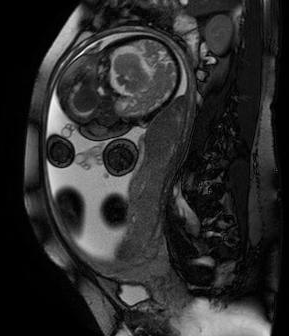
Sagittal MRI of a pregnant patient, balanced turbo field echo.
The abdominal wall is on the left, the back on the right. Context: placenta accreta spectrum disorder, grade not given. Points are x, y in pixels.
Position of the fetal brain: (148, 64).
Position of the fetal trunk: (87, 98).
Position of the iliopsoas muscle: (221, 112).
Position of the placenta: (163, 121).
Position of the amniotic fluid: (91, 182) and (96, 240).